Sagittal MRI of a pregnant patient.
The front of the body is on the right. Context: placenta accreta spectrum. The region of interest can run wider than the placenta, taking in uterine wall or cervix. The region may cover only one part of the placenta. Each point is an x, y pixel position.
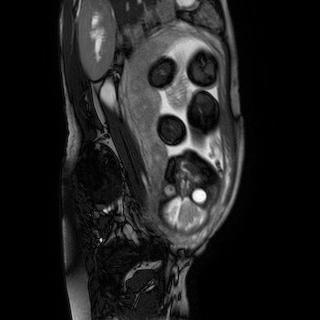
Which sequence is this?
Balanced turbo field echo.
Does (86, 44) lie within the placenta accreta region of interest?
No, it lies outside the region.
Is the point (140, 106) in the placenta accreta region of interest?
Yes.